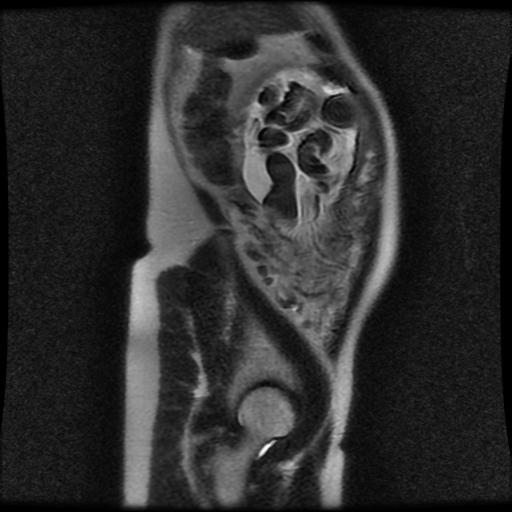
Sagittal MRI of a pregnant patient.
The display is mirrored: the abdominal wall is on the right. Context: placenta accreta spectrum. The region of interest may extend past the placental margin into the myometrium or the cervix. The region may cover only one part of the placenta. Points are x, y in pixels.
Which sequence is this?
Single-shot turbo spin echo.
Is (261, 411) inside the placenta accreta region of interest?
No.
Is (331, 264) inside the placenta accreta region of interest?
Yes, it is inside.